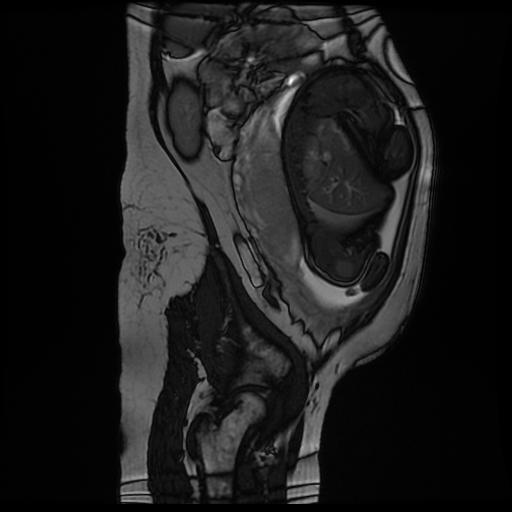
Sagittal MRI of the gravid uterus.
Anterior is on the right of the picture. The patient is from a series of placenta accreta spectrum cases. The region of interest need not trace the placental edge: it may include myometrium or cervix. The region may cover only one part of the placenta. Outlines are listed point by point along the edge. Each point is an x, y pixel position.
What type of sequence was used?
BTFE (balanced gradient echo).
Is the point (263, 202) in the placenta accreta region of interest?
Yes, it lies within the region.
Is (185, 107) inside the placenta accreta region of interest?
No, it is outside.
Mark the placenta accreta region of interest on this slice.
Placenta accreta region of interest: outline (267, 104) (254, 110) (239, 135) (232, 169) (239, 205) (265, 261) (298, 295) (300, 239).